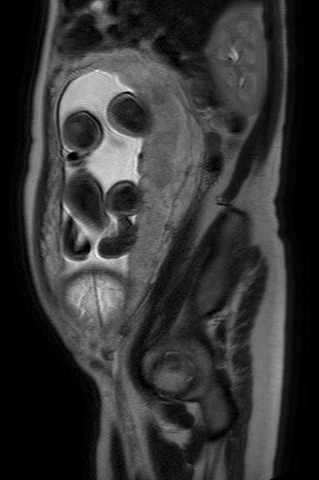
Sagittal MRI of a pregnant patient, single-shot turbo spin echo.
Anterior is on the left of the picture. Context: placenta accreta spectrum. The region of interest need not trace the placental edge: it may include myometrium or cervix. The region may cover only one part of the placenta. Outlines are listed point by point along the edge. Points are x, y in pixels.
Region of interest for placenta accreta: outline (125, 47) (152, 55) (187, 81) (205, 146) (195, 198) (148, 301) (130, 322) (129, 254) (152, 109) (129, 83) (92, 60).
- The region fills about 8% of the picture.
- At its thickest the region measures about 20% of its long extent.